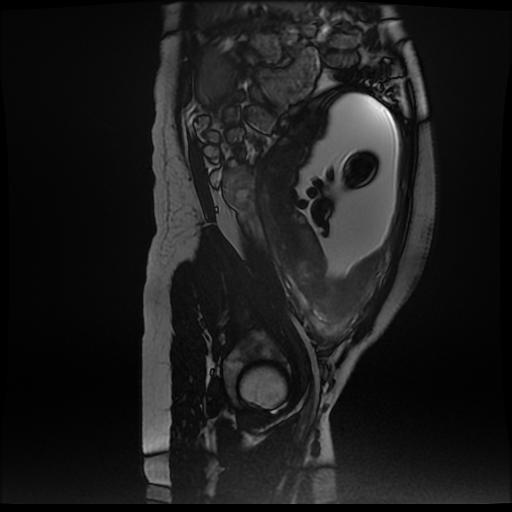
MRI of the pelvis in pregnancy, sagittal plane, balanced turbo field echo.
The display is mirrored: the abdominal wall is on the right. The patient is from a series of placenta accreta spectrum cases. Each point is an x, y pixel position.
Maternal bowel: (270, 46).
Amniotic fluid: (361, 121) and (352, 223).
Subcutaneous fat: (176, 207).
Iliopsoas muscle: (251, 275).
Gluteal muscle: (188, 377).